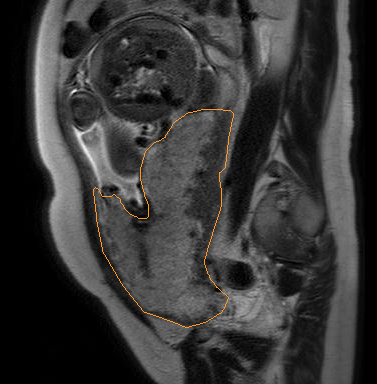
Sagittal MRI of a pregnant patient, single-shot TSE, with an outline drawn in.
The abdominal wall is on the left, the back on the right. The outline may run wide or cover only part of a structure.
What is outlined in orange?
The region of interest for placenta accreta. It spans about 55% of the picture's height.